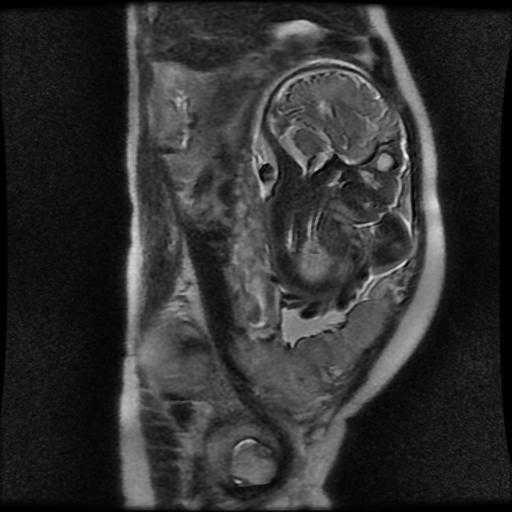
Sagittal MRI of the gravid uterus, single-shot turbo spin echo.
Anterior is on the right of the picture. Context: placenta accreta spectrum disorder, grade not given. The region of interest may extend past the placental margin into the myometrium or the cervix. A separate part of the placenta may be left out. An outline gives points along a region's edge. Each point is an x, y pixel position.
- The region of interest for placenta accreta spans about 50% of the picture's height.
Region of interest for placenta accreta: outline 242,153 228,278 236,348 253,385 281,414 301,419 329,406 351,383 394,310 406,274 367,299 338,331 308,338 298,348 289,345.